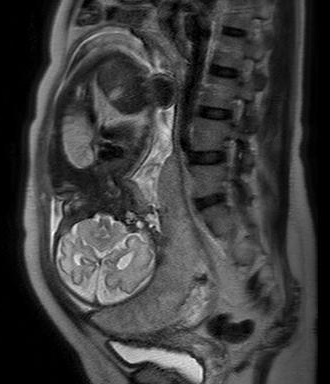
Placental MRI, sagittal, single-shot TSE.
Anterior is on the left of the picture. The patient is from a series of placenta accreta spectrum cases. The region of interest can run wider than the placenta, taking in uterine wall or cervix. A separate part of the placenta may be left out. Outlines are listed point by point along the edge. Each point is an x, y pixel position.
The placental region of interest spans about 50% of the picture's height.
Position of the placental region of interest: outline (170, 154) (179, 159) (185, 205) (217, 274) (218, 292) (204, 319) (187, 329) (156, 340) (111, 337) (88, 317) (149, 293) (162, 248) (159, 182).